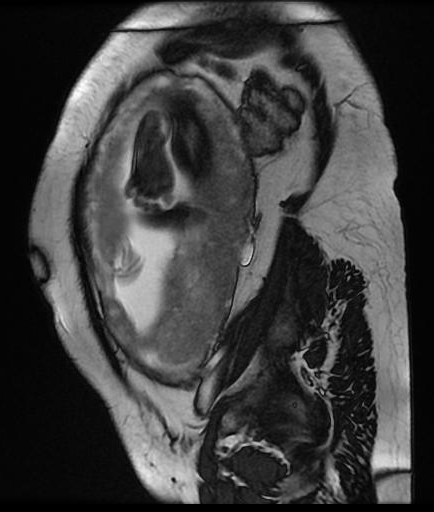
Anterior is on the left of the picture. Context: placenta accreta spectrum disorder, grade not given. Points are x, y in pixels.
MRI of the pelvis in pregnancy, sagittal plane, balanced turbo field echo.
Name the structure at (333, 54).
Subcutaneous fat.
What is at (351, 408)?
Gluteal muscle.
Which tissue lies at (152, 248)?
Amniotic fluid.
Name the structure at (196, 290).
Placenta.
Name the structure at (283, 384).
Hip bone.